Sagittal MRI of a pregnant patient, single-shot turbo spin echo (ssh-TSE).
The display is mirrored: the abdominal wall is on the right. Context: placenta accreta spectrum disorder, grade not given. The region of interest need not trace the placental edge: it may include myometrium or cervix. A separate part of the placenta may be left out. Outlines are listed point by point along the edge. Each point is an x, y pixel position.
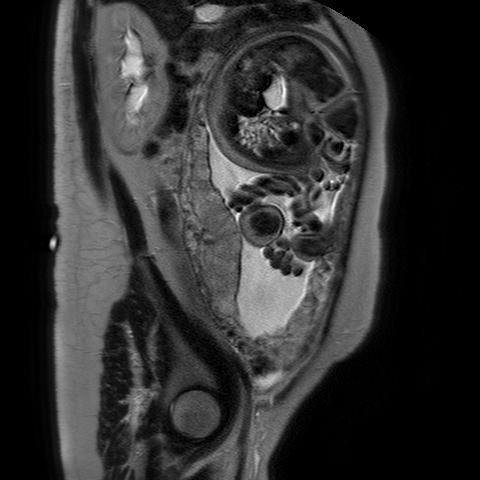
Position of the placental region of interest: outline 195,115 183,166 182,188 185,226 194,270 216,320 250,367 262,372 274,370 299,357 317,321 332,278 332,255 318,264 301,311 292,326 280,335 251,340 243,328 236,306 238,237 231,214 209,175 205,138.
Measurements: From top to bottom the region covers roughly 55% of the picture.